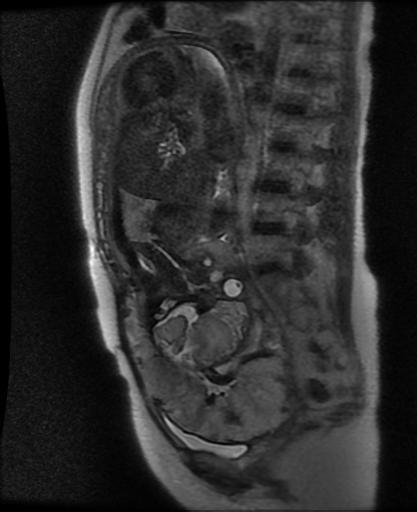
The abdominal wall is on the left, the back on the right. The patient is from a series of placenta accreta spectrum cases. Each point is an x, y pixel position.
Placental MRI, sagittal, single-shot TSE.
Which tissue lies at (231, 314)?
Fetal face or neck.
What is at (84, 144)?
Subcutaneous fat.
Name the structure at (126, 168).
Fetal trunk.